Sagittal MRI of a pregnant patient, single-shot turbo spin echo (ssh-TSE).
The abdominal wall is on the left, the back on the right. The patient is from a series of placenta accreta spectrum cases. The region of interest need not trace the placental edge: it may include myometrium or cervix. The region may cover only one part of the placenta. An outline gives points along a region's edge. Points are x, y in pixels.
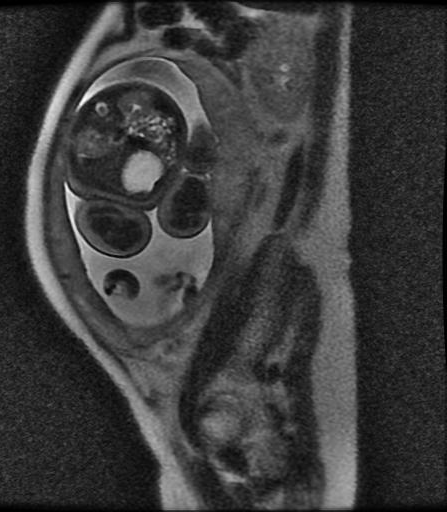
The placenta accreta region of interest fills about 6% of the picture. From top to bottom the region covers roughly 60% of the picture.
Placenta accreta region of interest: outline 172,51 208,61 235,87 251,125 251,176 241,217 206,309 188,345 184,350 162,357 136,356 117,349 97,332 50,253 51,164 59,148 64,173 64,207 74,243 96,294 117,317 132,325 165,326 196,297 214,261 213,174 217,168 220,141 195,84 174,61.